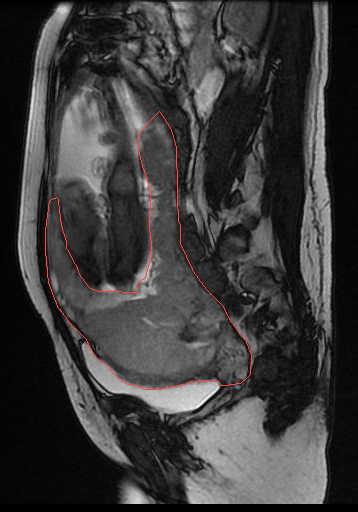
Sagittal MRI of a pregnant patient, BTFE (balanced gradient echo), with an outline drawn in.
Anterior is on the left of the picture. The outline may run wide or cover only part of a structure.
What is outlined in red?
The region of interest for placenta accreta. It takes up about 12% of the picture's area.